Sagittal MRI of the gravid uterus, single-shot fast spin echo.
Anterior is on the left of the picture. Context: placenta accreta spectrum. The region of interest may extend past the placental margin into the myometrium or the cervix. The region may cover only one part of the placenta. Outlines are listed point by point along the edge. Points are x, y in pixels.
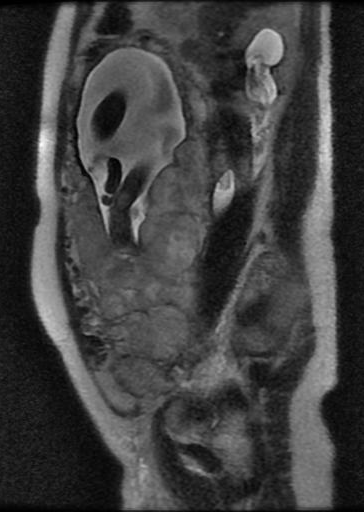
Placental region of interest: outline (197, 128) (205, 200) (196, 321) (163, 392) (133, 395) (92, 366) (66, 240) (68, 143) (93, 190) (106, 238) (130, 254) (147, 219) (152, 184).
- The region spans about 55% of the picture's height.